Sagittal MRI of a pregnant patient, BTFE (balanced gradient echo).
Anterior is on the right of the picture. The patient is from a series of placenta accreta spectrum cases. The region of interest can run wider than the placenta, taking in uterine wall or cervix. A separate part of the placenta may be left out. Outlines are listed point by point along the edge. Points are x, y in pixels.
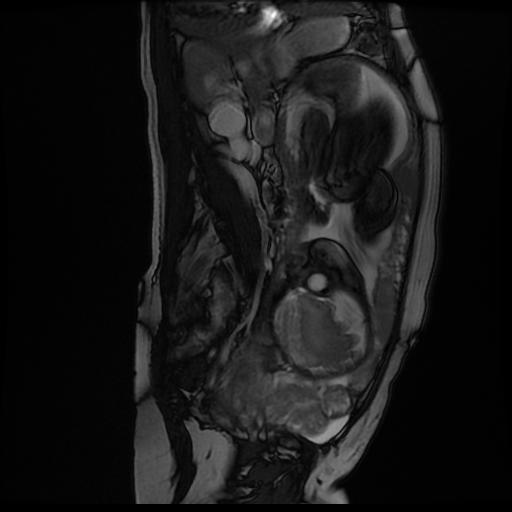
Region of interest for placenta accreta: outline 389,272 377,281 378,334 373,355 347,385 341,387 307,387 295,382 281,367 267,335 265,310 269,287 247,335 222,370 219,392 212,404 215,416 233,428 263,425 315,436 323,432 330,419 343,417 354,410 376,371 392,330 397,285 394,274.
- The region spans about 30% of the picture's height.
- It fills about 4% of the picture.